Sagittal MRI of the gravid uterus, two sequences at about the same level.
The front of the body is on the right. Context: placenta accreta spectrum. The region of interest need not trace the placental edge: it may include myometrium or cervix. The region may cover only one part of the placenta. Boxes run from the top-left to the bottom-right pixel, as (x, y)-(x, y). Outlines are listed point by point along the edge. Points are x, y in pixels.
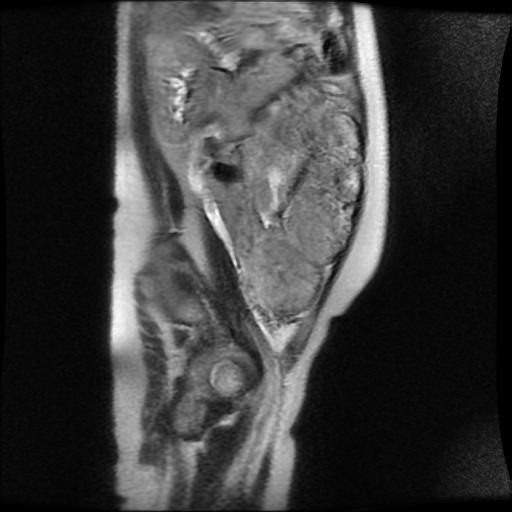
Image 1, single-shot turbo spin echo (ssh-TSE): placental region of interest, outline (301, 89) (282, 93) (252, 135) (220, 208) (233, 231) (251, 303) (278, 322) (304, 313) (323, 265) (340, 252) (362, 182) (356, 127) (349, 112) (333, 106) (274, 228) (256, 221) (254, 210) (268, 199) (263, 171) (293, 164) (307, 136) (314, 99).
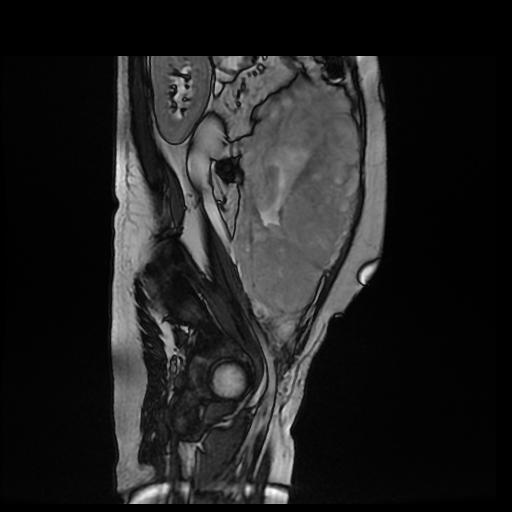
Image 2, balanced steady-state free precession: region of interest, box (236, 87)-(358, 319).